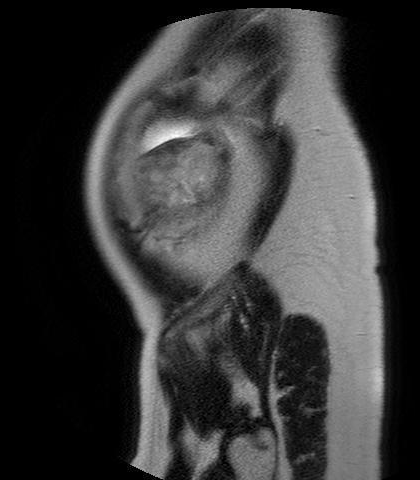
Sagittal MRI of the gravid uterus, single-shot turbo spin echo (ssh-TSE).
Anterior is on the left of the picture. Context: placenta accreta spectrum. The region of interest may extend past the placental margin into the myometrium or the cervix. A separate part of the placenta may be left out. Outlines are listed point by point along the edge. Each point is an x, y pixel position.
- The region of interest for placenta accreta is at most about 70% as thick as it is long.
- From top to bottom the region covers roughly 20% of the picture.
Region of interest for placenta accreta: outline (208, 130) (217, 131) (227, 153) (218, 199) (204, 225) (169, 233) (137, 221) (118, 190) (118, 168) (168, 141).